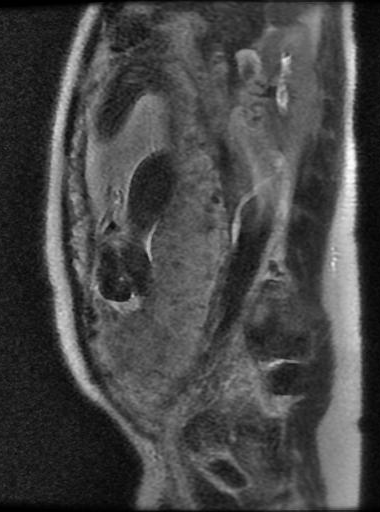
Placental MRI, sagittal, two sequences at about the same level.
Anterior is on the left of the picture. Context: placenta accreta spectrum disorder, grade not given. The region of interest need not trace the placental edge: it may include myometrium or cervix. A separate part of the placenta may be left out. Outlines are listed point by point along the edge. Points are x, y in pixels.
Image 1, single-shot turbo spin echo: placental region of interest, outline 186,106 218,162 228,235 224,295 193,374 161,400 133,397 105,385 85,343 83,298 90,294 120,313 150,303 158,280 146,249 183,166.
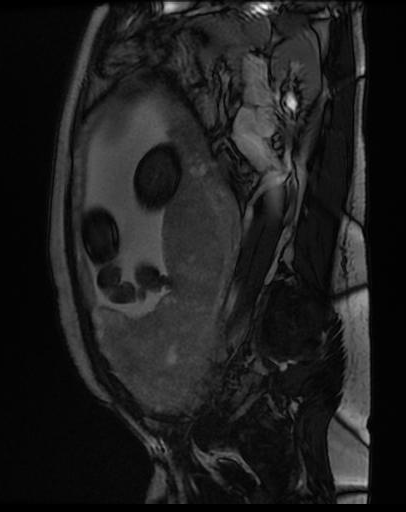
Image 2, balanced turbo field echo: region of interest, outline 179,114 200,121 237,201 241,236 219,306 216,363 198,397 175,414 143,407 118,387 84,304 83,275 96,306 120,317 153,311 173,290 162,234 165,208 183,171.